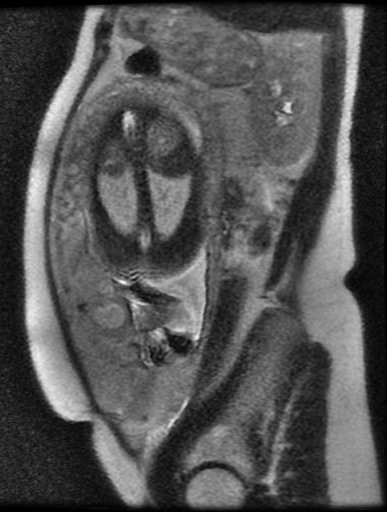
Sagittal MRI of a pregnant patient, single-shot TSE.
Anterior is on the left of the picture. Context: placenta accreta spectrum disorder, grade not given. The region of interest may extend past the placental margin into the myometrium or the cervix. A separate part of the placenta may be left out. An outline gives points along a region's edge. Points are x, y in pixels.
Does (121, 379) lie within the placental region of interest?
Yes.
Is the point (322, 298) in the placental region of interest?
No.
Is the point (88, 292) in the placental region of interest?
Yes.
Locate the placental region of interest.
Placental region of interest: outline 73,247 89,250 124,298 131,343 147,365 164,366 198,344 190,387 171,418 145,436 100,402 72,340 57,275.